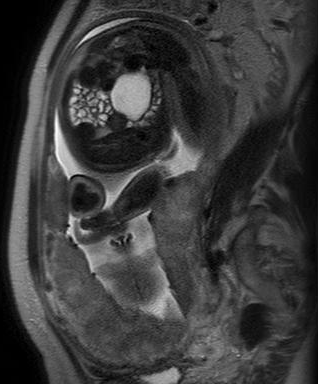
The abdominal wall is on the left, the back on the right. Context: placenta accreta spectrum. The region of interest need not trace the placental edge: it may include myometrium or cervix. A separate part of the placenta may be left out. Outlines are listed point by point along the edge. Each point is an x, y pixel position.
MRI of the pelvis in pregnancy, sagittal plane, single-shot turbo spin echo (ssh-TSE).
The placental region of interest takes up about 14% of the picture's area.
Placental region of interest: outline 45,170 60,173 66,184 63,235 85,257 90,276 124,314 169,326 182,326 184,319 156,240 154,203 170,179 199,173 215,177 203,201 200,233 218,297 205,329 178,357 141,369 110,365 86,357 65,334 42,292.